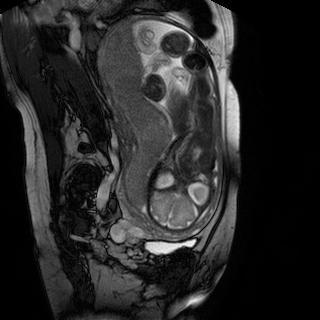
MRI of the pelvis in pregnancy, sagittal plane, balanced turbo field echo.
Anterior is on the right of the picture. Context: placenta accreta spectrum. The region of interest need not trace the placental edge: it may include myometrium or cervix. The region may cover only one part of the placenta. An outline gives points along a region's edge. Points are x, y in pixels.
Position of the placental region of interest: outline 127,16 104,35 98,62 117,131 122,169 117,189 122,209 130,219 146,199 147,177 168,141 171,125 142,97 141,65.
- The region is at most about 25% as thick as it is long.